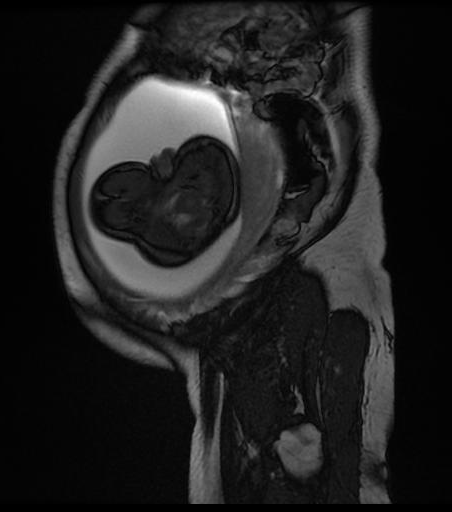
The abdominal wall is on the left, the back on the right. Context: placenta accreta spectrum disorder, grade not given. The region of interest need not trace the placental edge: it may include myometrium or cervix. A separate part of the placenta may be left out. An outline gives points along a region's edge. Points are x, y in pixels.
Placental MRI, sagittal, balanced turbo field echo.
Position of the placenta accreta region of interest: outline 227,89 245,92 252,103 254,117 267,124 277,138 280,185 266,226 243,267 237,292 213,307 179,320 171,317 172,314 195,302 216,281 239,236 244,218 241,145.
- The region is at most about 15% as thick as it is long.
- It takes up about 3% of the picture's area.